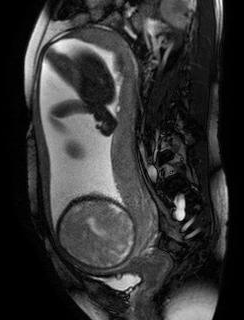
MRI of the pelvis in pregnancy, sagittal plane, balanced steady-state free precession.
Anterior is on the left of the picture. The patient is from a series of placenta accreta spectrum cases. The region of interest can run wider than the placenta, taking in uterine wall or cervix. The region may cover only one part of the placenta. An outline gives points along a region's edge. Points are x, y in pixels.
The placenta accreta region of interest fills about 9% of the picture. It is at most about 15% as thick as it is long.
Position of the placenta accreta region of interest: outline (88, 24) (104, 25) (122, 34) (133, 50) (140, 69) (137, 155) (160, 218) (159, 234) (148, 246) (156, 247) (174, 259) (167, 274) (153, 284) (144, 282) (135, 272) (120, 269) (132, 256) (138, 237) (137, 222) (120, 191) (111, 163) (113, 133) (121, 108) (123, 74) (115, 70) (117, 56) (114, 50) (75, 36) (67, 36) (79, 26).